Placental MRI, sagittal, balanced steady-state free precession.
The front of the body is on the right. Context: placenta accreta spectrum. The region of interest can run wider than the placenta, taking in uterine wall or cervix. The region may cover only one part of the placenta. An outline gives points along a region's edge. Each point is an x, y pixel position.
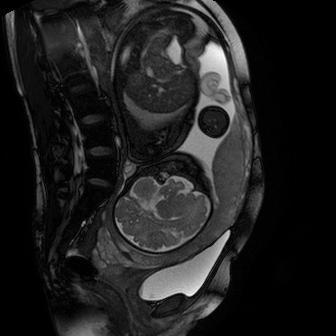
Placenta accreta region of interest: outline (237, 112) (234, 113) (231, 130) (220, 144) (213, 161) (218, 205) (209, 224) (181, 250) (162, 257) (148, 257) (134, 251) (120, 238) (111, 215) (112, 197) (96, 233) (93, 257) (97, 270) (106, 280) (121, 289) (129, 287) (155, 269) (195, 255) (234, 221) (245, 197) (251, 164) (251, 129) (248, 119).
Measurements: The region fills about 6% of the picture.